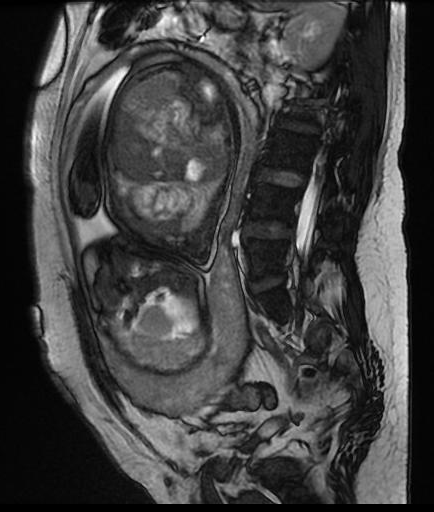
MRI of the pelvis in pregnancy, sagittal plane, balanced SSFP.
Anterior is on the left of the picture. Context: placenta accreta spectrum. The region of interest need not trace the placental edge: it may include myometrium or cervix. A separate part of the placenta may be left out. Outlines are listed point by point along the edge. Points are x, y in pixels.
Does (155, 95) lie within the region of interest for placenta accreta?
No, it is outside.
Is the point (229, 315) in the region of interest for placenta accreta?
Yes, it lies within the region.
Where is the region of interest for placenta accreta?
Region of interest for placenta accreta: outline 238,94 249,97 260,119 240,212 230,236 246,318 246,348 241,370 228,383 199,408 171,418 161,411 140,408 116,385 103,360 97,335 103,336 126,367 160,378 189,373 212,357 216,340 212,287 238,175 243,135.